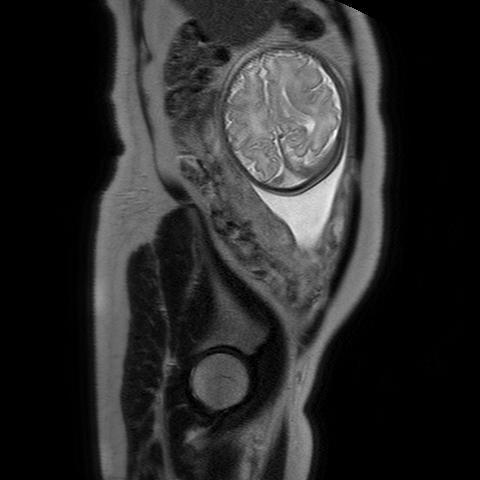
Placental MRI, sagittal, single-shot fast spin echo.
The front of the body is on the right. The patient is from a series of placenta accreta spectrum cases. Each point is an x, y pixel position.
{"maternal bowel": "(200, 52) and (189, 112)", "fetal brain": "(316, 125)", "placenta": "(247, 226)", "iliopsoas muscle": "(255, 308)", "gluteal muscle": "(152, 332)"}